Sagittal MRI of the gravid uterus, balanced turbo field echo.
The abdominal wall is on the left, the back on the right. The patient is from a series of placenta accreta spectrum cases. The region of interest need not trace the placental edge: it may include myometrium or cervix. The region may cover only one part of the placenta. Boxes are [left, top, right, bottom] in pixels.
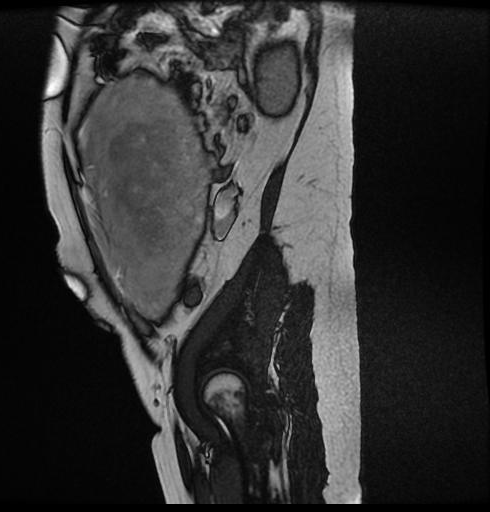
The placenta accreta region of interest takes up about 10% of the picture's area. It is at most about 50% as thick as it is long.
{"placenta accreta region of interest": "box [75, 68, 214, 323]"}